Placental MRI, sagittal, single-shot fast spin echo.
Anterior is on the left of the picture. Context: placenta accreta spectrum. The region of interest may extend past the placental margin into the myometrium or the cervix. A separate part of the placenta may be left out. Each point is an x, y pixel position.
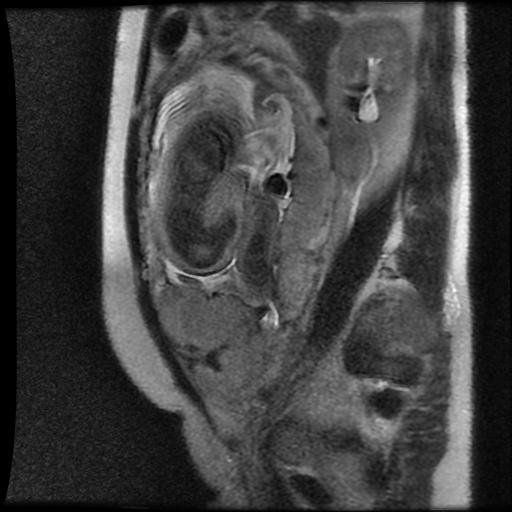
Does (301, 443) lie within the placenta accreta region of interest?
No, it lies outside the region.
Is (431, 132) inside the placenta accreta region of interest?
No.
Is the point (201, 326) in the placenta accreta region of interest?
Yes, it lies within the region.